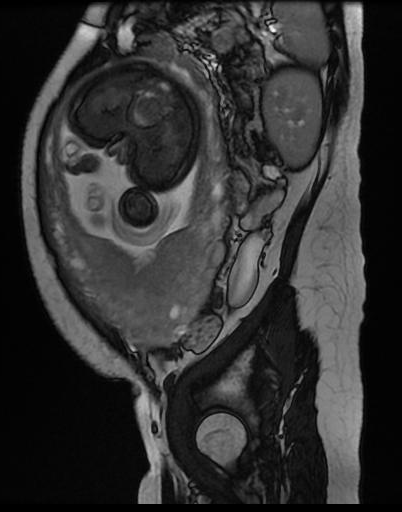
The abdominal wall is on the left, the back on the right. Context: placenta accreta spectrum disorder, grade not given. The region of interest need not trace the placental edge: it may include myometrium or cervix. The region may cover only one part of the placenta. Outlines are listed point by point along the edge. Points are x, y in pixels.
MRI of the pelvis in pregnancy, sagittal plane, balanced SSFP.
The region of interest for placenta accreta spans about 50% of the picture's height. It fills about 9% of the picture.
Region of interest for placenta accreta: outline 213,105 230,162 223,263 201,311 171,347 133,351 94,316 59,268 44,222 42,165 55,155 68,215 81,232 123,249 139,271 154,264 162,242 189,228.